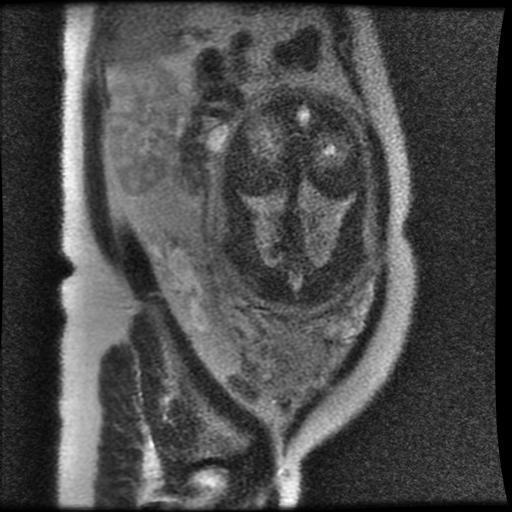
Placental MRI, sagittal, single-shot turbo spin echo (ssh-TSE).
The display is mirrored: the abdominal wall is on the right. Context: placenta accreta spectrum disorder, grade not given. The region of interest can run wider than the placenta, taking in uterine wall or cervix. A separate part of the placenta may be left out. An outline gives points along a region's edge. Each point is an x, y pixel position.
The placenta accreta region of interest fills about 2% of the picture. It is at most about 60% as thick as it is long.
Placenta accreta region of interest: outline 258,319 241,345 241,359 250,378 263,387 269,390 313,381 334,358 339,328 333,320 310,331 298,331.